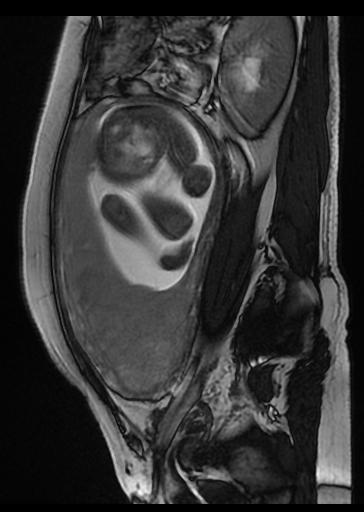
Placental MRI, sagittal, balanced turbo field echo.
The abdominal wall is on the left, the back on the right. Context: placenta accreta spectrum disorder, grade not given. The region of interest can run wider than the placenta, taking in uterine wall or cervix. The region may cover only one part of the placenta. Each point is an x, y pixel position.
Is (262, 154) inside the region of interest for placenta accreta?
No, it lies outside the region.
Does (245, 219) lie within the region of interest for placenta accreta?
No.
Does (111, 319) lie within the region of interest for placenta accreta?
Yes, it lies within the region.